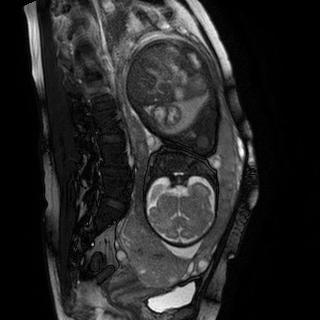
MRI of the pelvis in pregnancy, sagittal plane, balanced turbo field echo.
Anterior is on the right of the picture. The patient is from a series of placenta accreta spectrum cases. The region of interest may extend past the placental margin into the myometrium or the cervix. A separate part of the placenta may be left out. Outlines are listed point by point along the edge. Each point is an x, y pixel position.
Position of the region of interest for placenta accreta: outline 225,103 221,103 217,134 221,158 219,213 213,230 199,250 191,259 183,260 169,253 146,224 142,212 144,145 139,125 132,115 126,114 133,147 135,178 130,211 120,220 115,234 116,258 120,265 103,284 103,293 111,303 125,307 147,294 174,286 204,272 232,214 246,155.
From top to bottom the region covers roughly 65% of the picture.